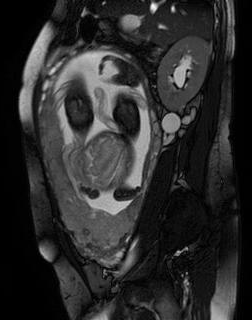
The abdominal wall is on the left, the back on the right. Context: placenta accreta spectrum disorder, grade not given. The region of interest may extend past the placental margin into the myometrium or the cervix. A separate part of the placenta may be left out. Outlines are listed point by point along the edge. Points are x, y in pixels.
MRI of the pelvis in pregnancy, sagittal plane, balanced SSFP.
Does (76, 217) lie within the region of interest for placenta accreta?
Yes.
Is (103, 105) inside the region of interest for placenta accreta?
No, it lies outside the region.
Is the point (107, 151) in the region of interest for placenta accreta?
No, it lies outside the region.
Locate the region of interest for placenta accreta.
Region of interest for placenta accreta: outline 49,93 60,128 63,170 76,197 92,209 115,217 143,193 128,242 113,255 97,262 81,253 61,224 39,129 42,109.